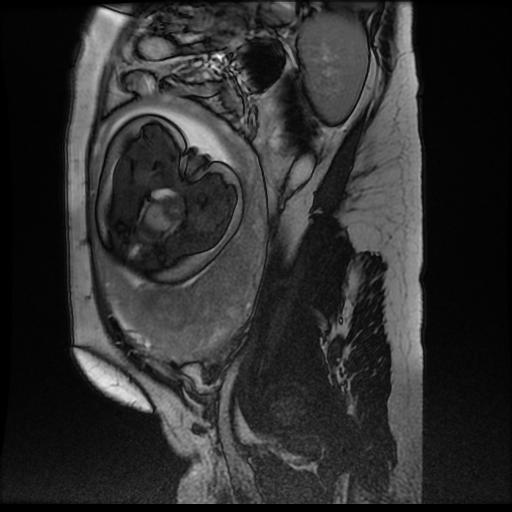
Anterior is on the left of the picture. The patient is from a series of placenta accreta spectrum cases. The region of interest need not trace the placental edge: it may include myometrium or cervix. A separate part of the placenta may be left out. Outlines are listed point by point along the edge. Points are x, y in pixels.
Sagittal MRI of the gravid uterus, balanced SSFP.
- The region of interest for placenta accreta spans about 45% of the picture's height.
- It fills about 6% of the picture.
Region of interest for placenta accreta: outline 217,119 253,150 263,173 267,195 264,266 250,323 228,357 207,362 167,361 148,354 126,336 106,300 94,239 109,251 128,283 139,289 187,289 199,278 241,231 246,204 234,155 213,120.